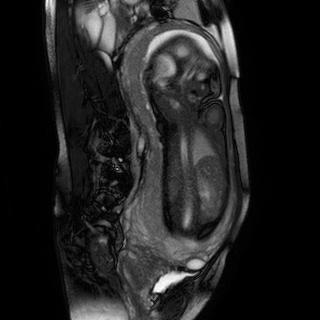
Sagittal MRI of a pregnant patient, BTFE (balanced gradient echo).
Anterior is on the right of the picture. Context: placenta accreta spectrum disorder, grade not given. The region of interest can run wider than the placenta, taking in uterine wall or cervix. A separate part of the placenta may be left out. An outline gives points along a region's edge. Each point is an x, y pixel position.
At its thickest the placental region of interest measures about 20% of its long extent.
Position of the placental region of interest: outline (175, 17) (148, 22) (137, 31) (126, 42) (120, 72) (136, 126) (146, 140) (140, 178) (124, 210) (127, 246) (119, 253) (120, 275) (127, 290) (135, 295) (165, 273) (182, 267) (193, 271) (205, 262) (201, 245) (167, 235) (161, 223) (161, 148) (139, 79) (147, 43) (160, 30) (184, 29) (205, 37) (196, 23).